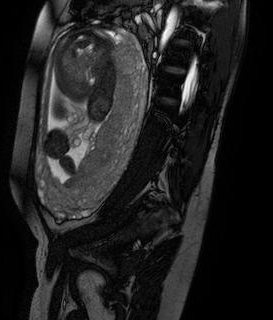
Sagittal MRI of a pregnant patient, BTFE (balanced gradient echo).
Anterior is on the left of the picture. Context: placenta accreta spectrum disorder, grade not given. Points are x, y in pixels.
Position of the paraspinal muscle: (225, 21).
Position of the umbilical cord: (83, 141).
Position of the placenta: (102, 156) and (80, 181).
Position of the iliopsoas muscle: (115, 218).
Position of the subcutaneous fat: (188, 230).
Position of the gluteal muscle: (148, 296).